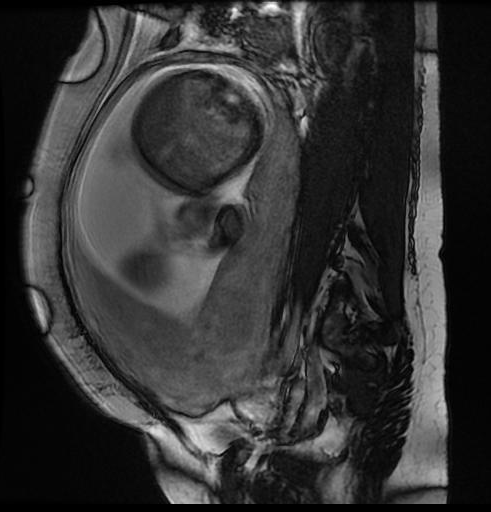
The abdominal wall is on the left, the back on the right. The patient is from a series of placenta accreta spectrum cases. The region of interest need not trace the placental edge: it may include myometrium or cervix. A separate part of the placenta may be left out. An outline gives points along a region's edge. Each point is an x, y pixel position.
Placental MRI, sagittal, balanced SSFP.
The placental region of interest takes up about 10% of the picture's area.
Placental region of interest: outline 284,102 297,167 282,276 265,333 267,378 206,413 174,413 126,380 95,341 76,290 72,216 82,249 128,295 173,316 196,317 224,258 249,227 246,190.